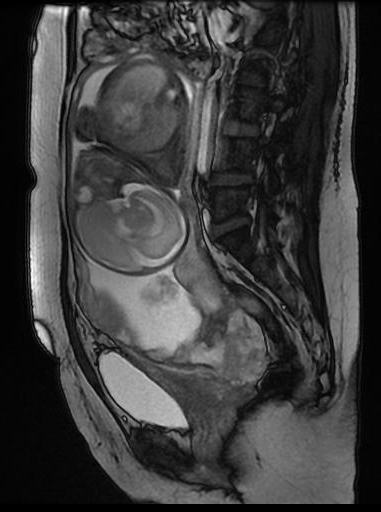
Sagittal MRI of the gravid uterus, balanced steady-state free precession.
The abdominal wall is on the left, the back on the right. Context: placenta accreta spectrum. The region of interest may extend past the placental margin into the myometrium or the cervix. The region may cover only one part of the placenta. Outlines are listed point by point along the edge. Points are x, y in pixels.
The placenta accreta region of interest spans about 40% of the picture's height.
Placenta accreta region of interest: outline 192,202 213,261 228,290 257,324 270,362 259,375 256,397 221,413 194,406 180,408 98,331 77,300 74,245 86,262 96,297 102,290 120,308 132,348 159,347 176,353 179,344 195,335 203,316 175,270 191,238 185,208.